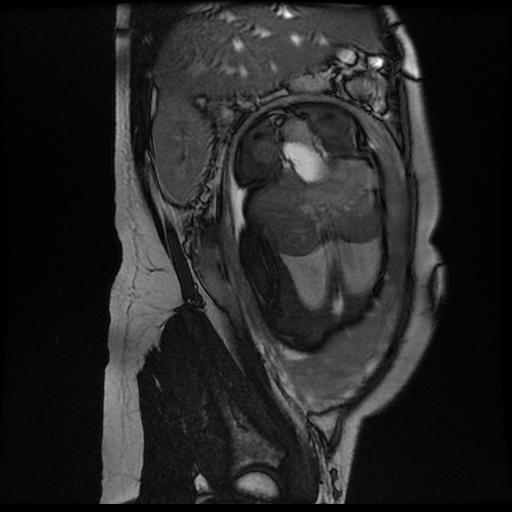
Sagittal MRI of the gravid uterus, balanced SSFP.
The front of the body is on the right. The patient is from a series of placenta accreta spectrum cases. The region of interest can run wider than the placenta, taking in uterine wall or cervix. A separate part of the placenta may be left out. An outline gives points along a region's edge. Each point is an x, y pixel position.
Placenta accreta region of interest: outline (373, 125) (382, 150) (393, 204) (391, 240) (381, 295) (361, 329) (332, 340) (306, 363) (269, 354) (283, 390) (311, 412) (325, 412) (346, 403) (361, 386) (377, 366) (391, 338) (402, 301) (408, 172) (383, 133).
Measurements: The region is at most about 20% as thick as it is long. It fills about 4% of the picture.